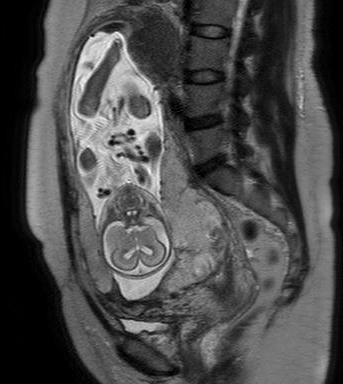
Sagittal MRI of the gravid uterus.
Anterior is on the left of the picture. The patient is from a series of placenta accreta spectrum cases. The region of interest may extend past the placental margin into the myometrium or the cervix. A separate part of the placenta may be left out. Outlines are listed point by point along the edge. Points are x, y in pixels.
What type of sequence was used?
Single-shot TSE.
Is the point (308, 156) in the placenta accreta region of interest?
No, it lies outside the region.
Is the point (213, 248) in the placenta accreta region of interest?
Yes.
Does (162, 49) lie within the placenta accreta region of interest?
No.
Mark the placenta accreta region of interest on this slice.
Placenta accreta region of interest: outline (173, 125) (182, 134) (196, 177) (232, 223) (253, 273) (247, 302) (222, 321) (176, 316) (134, 319) (115, 313) (90, 286) (81, 265) (74, 175) (92, 210) (98, 253) (122, 296) (129, 300) (147, 296) (175, 262) (160, 192) (164, 141).